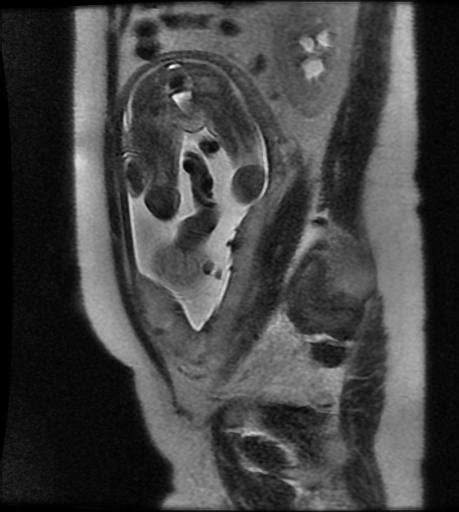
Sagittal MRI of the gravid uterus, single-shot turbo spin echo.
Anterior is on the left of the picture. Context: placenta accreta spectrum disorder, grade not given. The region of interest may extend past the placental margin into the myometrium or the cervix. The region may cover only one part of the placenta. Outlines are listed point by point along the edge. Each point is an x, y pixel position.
- The placental region of interest fills about 3% of the picture.
- It spans about 35% of the picture's height.
Placental region of interest: outline 264,200 258,279 237,340 221,367 198,379 185,375 142,319 135,275 163,289 192,330 196,334 202,331 222,306 230,287 241,227 254,205.